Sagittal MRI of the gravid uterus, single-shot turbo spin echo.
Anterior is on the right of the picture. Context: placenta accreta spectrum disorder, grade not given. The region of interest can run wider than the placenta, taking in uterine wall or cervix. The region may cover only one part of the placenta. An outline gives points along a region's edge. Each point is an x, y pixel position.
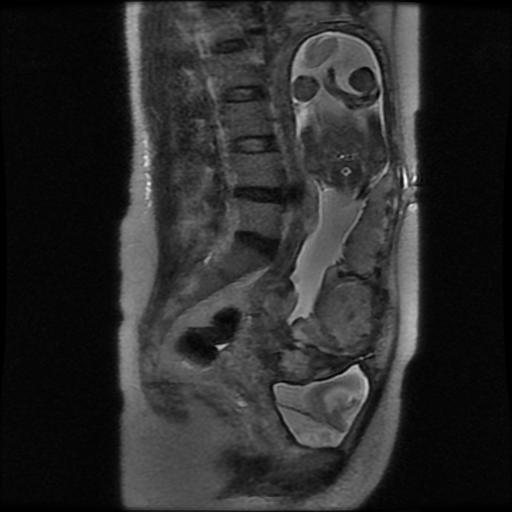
Position of the placenta accreta region of interest: outline (297, 156) (293, 171) (305, 188) (287, 237) (252, 296) (244, 327) (243, 364) (272, 384) (343, 372) (373, 347) (383, 318) (378, 288) (398, 191) (393, 171) (376, 186) (313, 311) (285, 327) (297, 305) (297, 289) (288, 279) (295, 248) (317, 224) (320, 207).
The region fills about 7% of the picture. It spans about 45% of the picture's height.